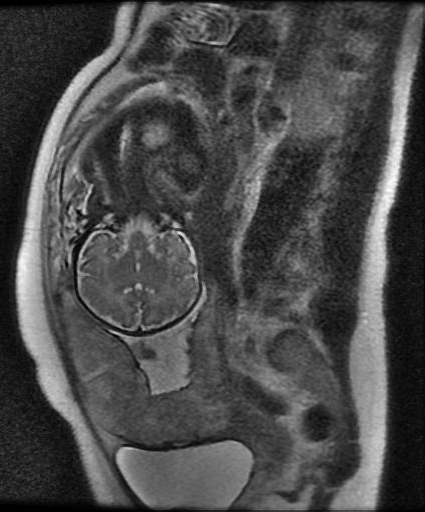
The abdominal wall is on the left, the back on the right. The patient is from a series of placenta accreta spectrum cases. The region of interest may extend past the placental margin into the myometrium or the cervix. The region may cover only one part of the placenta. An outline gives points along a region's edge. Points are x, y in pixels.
MRI of the pelvis in pregnancy, sagittal plane, single-shot fast spin echo.
The placental region of interest spans about 35% of the picture's height. It takes up about 8% of the picture's area.
Position of the placental region of interest: outline 59,264 64,265 68,295 99,327 119,338 138,364 146,391 155,395 179,394 187,387 192,331 216,298 219,352 229,390 263,417 281,425 283,441 269,451 228,440 144,445 111,433 86,408 72,378 53,306 52,277.